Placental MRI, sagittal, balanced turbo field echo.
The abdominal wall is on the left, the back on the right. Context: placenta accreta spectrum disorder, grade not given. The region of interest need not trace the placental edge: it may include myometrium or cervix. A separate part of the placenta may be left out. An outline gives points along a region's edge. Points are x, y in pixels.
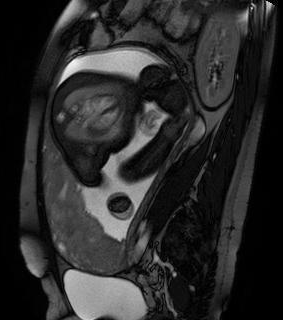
- The placenta accreta region of interest is at most about 30% as thick as it is long.
Position of the placenta accreta region of interest: outline 46,133 73,180 84,212 107,236 123,240 126,261 117,272 83,271 61,257 43,207 40,150.